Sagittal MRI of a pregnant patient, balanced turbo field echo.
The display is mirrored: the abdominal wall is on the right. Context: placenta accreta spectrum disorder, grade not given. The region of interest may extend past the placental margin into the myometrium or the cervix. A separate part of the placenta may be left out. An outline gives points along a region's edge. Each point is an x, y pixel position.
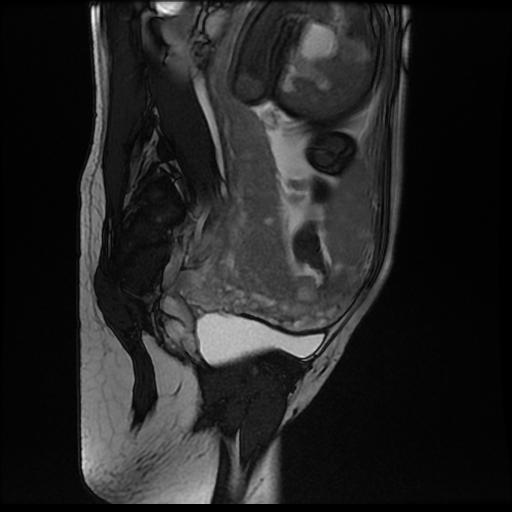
Measurements: The placental region of interest spans about 60% of the picture's height.
Position of the placental region of interest: outline (222, 38) (211, 62) (210, 90) (224, 137) (227, 307) (281, 330) (307, 333) (332, 325) (366, 282) (379, 240) (377, 187) (366, 162) (354, 160) (325, 202) (332, 257) (324, 282) (318, 288) (310, 275) (291, 277) (267, 138) (259, 118) (224, 85) (229, 41).